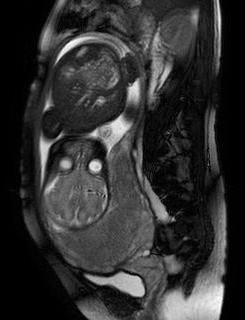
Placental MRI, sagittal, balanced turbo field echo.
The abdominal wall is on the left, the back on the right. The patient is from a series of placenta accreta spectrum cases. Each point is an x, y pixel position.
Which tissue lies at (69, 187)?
Fetal brain.
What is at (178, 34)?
Maternal kidney.
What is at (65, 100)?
Fetal trunk.
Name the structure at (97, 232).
Placenta.
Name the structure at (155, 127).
Iliopsoas muscle.